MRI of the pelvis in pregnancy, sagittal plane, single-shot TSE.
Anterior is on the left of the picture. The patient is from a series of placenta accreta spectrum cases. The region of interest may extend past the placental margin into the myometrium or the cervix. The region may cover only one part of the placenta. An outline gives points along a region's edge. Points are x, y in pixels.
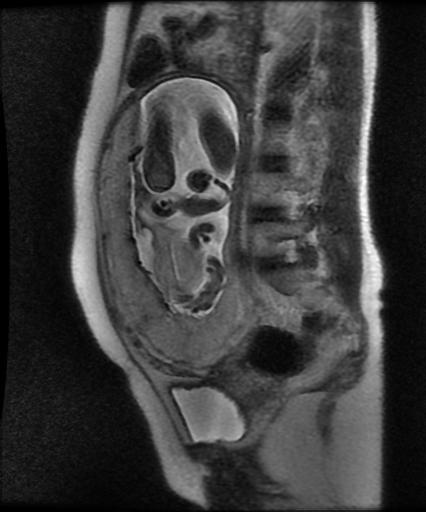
{"placenta accreta region of interest": "outline (134, 102) (127, 223) (142, 269) (157, 289) (163, 307) (173, 314) (202, 319) (222, 299) (227, 281) (223, 247) (238, 187) (238, 260) (250, 317) (245, 339) (227, 359) (204, 374) (186, 375) (158, 367) (141, 352) (119, 315) (98, 204) (106, 146) (121, 116)"}
The region spans about 55% of the picture's height.